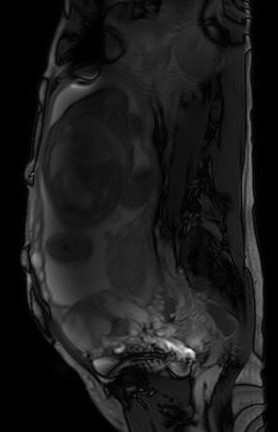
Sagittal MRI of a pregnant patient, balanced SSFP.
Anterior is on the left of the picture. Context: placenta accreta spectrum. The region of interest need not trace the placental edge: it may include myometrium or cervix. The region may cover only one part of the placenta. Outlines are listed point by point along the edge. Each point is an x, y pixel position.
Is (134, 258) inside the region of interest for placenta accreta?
Yes.
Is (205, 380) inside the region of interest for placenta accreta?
No, it lies outside the region.
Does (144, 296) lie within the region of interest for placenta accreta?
Yes.
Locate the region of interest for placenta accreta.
Region of interest for placenta accreta: outline 148,206 167,288 166,330 158,337 135,338 119,352 83,356 55,322 52,304 74,305 113,286 107,245 122,224.